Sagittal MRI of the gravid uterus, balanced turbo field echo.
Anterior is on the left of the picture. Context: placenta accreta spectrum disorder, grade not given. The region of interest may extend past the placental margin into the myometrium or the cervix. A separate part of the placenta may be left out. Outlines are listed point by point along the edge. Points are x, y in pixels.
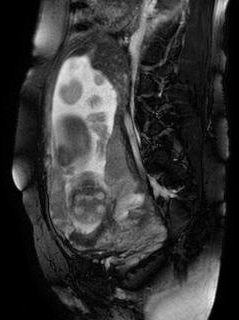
Position of the placental region of interest: outline 122,116 140,182 161,213 166,228 164,241 155,250 134,254 114,250 74,253 58,236 48,214 48,167 57,166 62,172 63,204 74,229 84,235 94,231 114,207 114,187 105,176 106,155 113,128.
Measurements: The region fills about 9% of the picture.